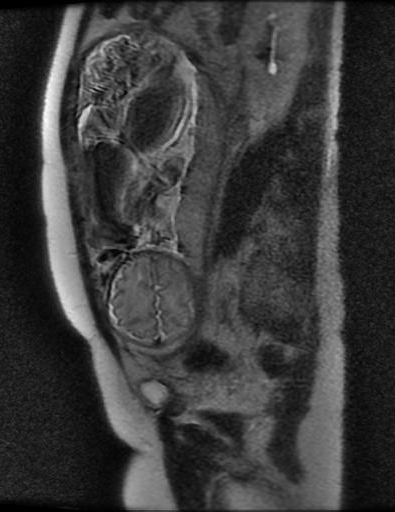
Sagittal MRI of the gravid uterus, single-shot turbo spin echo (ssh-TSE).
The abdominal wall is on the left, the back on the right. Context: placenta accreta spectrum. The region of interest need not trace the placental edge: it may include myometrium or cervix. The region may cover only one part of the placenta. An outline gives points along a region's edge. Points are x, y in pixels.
Placental region of interest: outline 200,69 211,76 226,122 206,241 203,286 184,258 174,216 195,152 200,113.
- From top to bottom the region covers roughly 40% of the picture.
- At its thickest the region measures about 15% of its long extent.